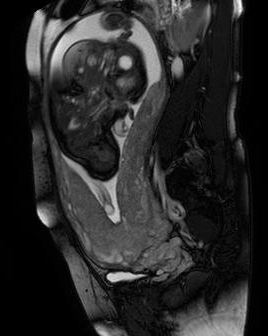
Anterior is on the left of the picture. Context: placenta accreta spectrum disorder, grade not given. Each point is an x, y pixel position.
Placental MRI, sagittal, balanced SSFP.
Amniotic fluid: (89, 27).
Placenta: (92, 210) and (116, 253).
Rectum or sigmoid colon: (191, 292).
Subcutaneous fat: (227, 313).